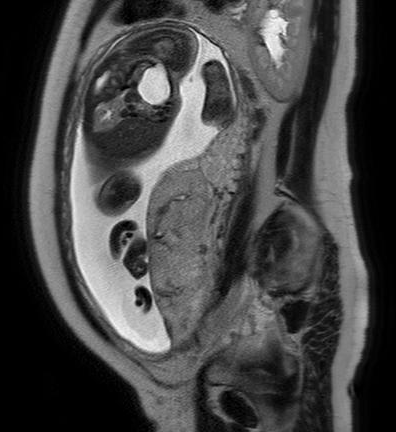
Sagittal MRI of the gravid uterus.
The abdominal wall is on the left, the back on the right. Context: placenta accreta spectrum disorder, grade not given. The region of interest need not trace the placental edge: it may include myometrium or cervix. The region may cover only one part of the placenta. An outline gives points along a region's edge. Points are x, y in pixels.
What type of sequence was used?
Single-shot turbo spin echo.
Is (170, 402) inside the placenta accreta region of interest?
No, it is outside.
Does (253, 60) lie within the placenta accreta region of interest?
No, it is outside.
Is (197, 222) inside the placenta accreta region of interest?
Yes, it is inside.
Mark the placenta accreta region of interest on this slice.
Placenta accreta region of interest: outline 190,160 243,161 243,167 220,254 214,304 195,343 174,350 154,299 149,208 166,172.